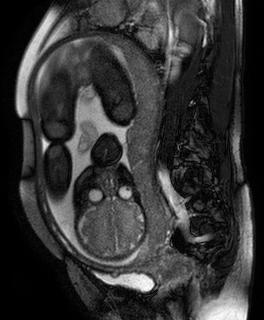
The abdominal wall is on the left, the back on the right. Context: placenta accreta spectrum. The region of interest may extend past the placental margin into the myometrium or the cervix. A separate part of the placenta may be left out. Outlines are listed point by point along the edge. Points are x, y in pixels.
Placental MRI, sagittal, balanced SSFP.
Region of interest for placenta accreta: outline 103,30 117,32 136,41 156,67 162,86 160,131 155,156 156,176 174,212 170,244 175,251 190,257 187,269 168,277 152,277 134,269 132,265 144,245 149,227 142,193 131,166 127,141 127,131 138,113 139,99 124,50 118,44 108,42 103,36.
The region fills about 8% of the picture.